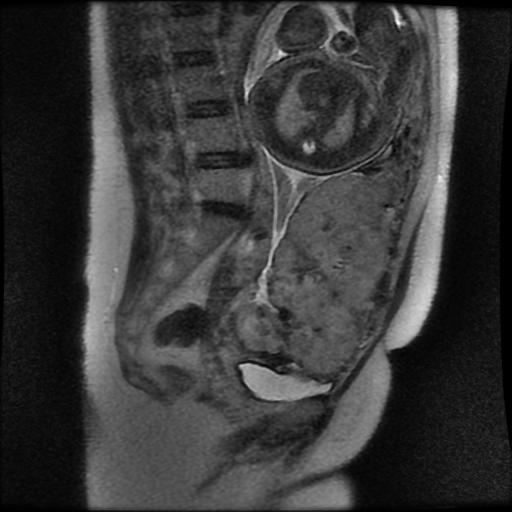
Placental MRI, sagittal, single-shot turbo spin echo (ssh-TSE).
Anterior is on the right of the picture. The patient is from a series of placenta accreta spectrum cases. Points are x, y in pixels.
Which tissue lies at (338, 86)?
Fetal trunk.
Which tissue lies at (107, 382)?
Subcutaneous fat.
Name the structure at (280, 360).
Myometrium.
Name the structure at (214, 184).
Maternal vertebral body.